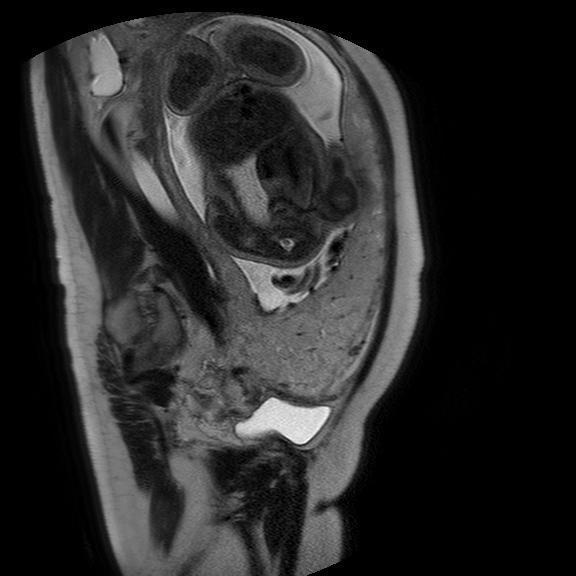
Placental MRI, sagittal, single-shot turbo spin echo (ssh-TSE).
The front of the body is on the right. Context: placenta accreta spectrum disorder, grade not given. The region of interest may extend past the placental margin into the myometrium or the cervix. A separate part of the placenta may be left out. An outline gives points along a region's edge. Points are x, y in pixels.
Region of interest for placenta accreta: outline 354,70 348,74 340,127 358,180 359,214 328,275 305,301 276,313 265,312 230,258 194,222 224,291 224,331 233,362 259,388 307,402 337,398 361,371 386,299 389,219 384,166 369,100.
- The region takes up about 7% of the picture's area.